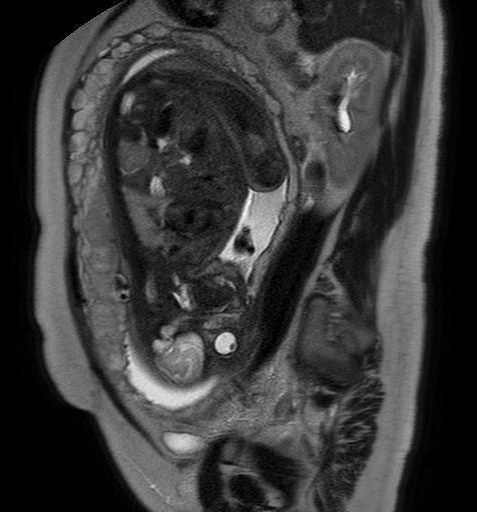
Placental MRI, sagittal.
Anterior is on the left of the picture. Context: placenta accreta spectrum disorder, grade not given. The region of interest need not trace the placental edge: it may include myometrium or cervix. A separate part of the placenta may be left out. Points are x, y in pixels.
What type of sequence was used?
Single-shot turbo spin echo.
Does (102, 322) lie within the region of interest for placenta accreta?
Yes, it lies within the region.
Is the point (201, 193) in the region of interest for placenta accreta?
No, it is outside.